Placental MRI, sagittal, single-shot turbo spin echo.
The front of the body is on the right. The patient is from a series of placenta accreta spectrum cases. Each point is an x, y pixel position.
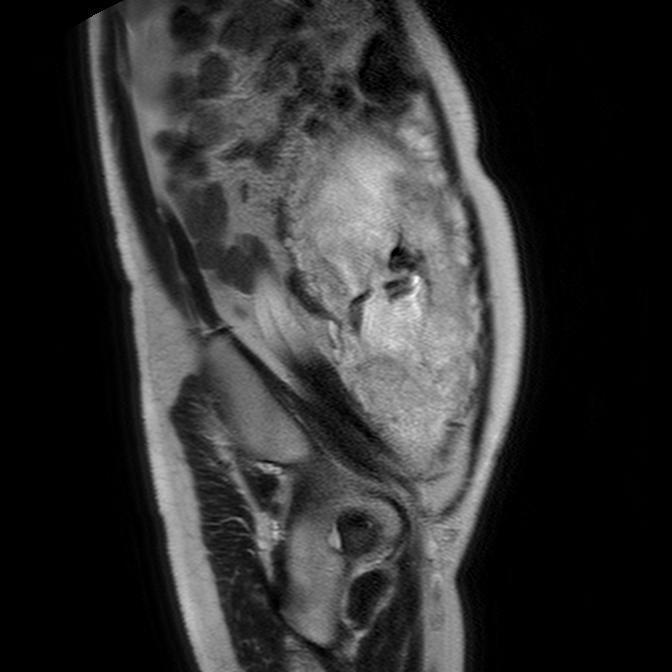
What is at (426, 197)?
Placenta.
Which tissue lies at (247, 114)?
Maternal bowel.